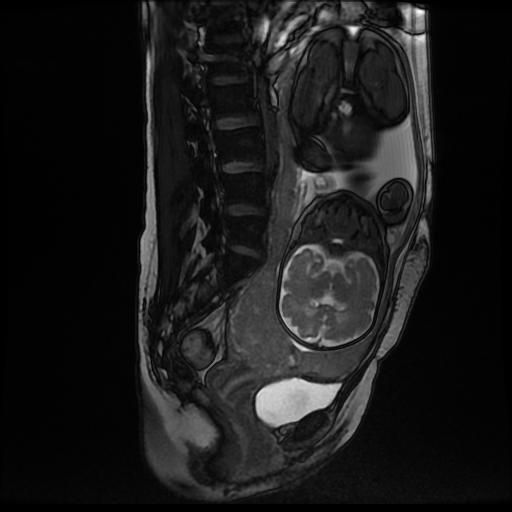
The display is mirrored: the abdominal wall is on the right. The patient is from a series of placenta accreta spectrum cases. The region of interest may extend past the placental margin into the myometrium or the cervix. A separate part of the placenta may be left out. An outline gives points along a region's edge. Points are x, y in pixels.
Sagittal MRI of a pregnant patient, BTFE (balanced gradient echo).
{"placental region of interest": "outline 287,62 273,84 278,92 279,120 279,154 269,215 273,253 229,305 226,351 223,360 207,371 204,381 222,406 244,405 255,390 298,375 316,382 339,380 357,366 383,322 367,341 352,348 305,355 283,337 275,321 275,271 297,184 297,163 289,152 286,119 292,67"}
The region takes up about 5% of the picture's area. From top to bottom the region covers roughly 65% of the picture.